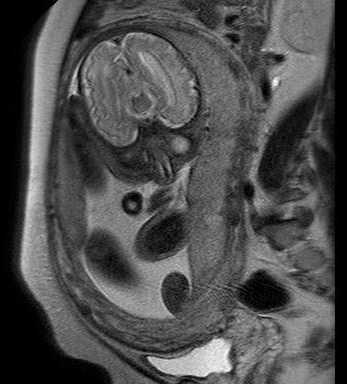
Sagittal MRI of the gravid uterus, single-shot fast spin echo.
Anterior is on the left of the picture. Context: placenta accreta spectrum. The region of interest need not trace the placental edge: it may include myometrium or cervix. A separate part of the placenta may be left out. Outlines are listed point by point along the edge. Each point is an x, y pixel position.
- The placental region of interest takes up about 11% of the picture's area.
- From top to bottom the region covers roughly 85% of the picture.
Position of the placental region of interest: outline 156,17 193,26 221,40 240,61 253,88 240,183 241,271 225,329 205,338 197,337 192,314 190,243 197,211 191,183 211,131 213,98 188,50 139,22.